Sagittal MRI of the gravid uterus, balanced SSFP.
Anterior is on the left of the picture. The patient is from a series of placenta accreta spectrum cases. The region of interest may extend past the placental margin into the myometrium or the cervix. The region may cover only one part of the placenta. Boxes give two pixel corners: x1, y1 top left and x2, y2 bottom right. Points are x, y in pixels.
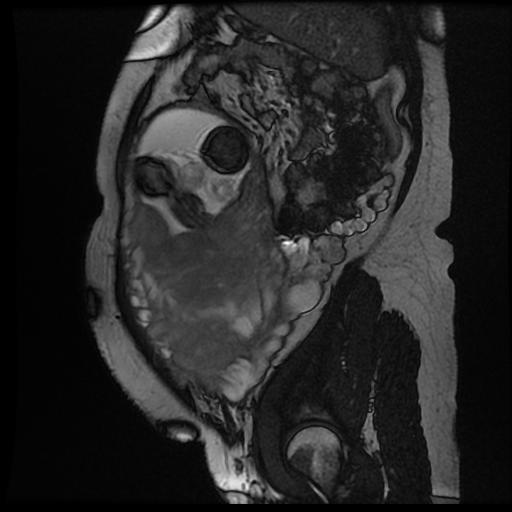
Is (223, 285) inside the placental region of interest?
Yes.
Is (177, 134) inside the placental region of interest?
No, it is outside.
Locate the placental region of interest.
Placental region of interest: box x1=128 y1=173 x2=284 y2=384.